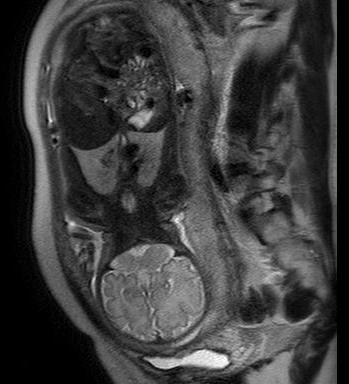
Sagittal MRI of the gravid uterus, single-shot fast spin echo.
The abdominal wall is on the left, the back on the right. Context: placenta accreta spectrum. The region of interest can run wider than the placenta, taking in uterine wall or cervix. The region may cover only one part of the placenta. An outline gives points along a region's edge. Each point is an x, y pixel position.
Placental region of interest: outline 182,19 190,23 201,41 207,63 203,134 207,179 216,210 229,236 239,280 231,321 243,329 243,344 230,349 204,346 197,339 213,314 213,290 210,266 200,255 186,223 194,184 184,161 184,126 193,91 176,66 168,36 168,31.
The region fills about 7% of the picture.